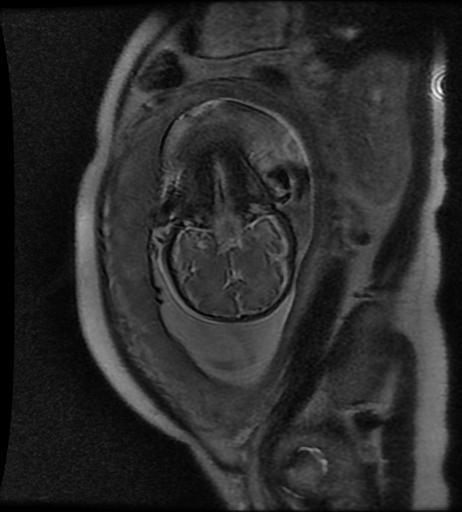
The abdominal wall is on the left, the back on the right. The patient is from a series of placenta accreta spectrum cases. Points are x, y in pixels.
Sagittal MRI of a pregnant patient, single-shot fast spin echo.
Maternal bowel: (269, 36) and (171, 75).
Placenta: (141, 225) and (142, 301).
Amniotic fluid: (244, 351).
Gluteal muscle: (397, 431).